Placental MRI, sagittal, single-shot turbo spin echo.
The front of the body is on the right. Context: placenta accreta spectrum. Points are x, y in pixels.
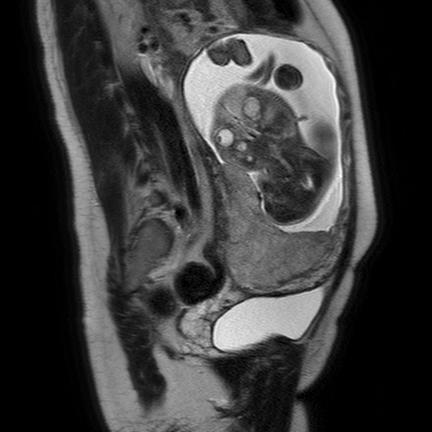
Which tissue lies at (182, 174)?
Iliopsoas muscle.
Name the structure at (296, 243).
Placenta.
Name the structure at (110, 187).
Gluteal muscle.
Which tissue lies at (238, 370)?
Hip or thigh muscle.